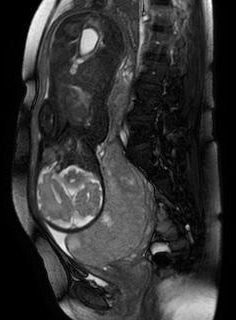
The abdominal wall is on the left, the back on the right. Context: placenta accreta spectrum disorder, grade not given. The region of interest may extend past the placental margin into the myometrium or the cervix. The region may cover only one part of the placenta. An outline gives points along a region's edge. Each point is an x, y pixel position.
Sagittal MRI of the gravid uterus, BTFE (balanced gradient echo).
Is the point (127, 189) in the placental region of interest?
Yes, it is inside.
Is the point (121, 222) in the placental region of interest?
Yes, it lies within the region.
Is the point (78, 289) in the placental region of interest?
No, it lies outside the region.
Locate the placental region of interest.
Placental region of interest: outline 131,57 135,58 133,89 120,140 123,151 145,175 152,191 154,227 147,245 132,261 149,262 150,278 144,288 130,287 81,262 66,243 66,235 93,228 108,204 108,183 101,159 112,132 111,99 116,77.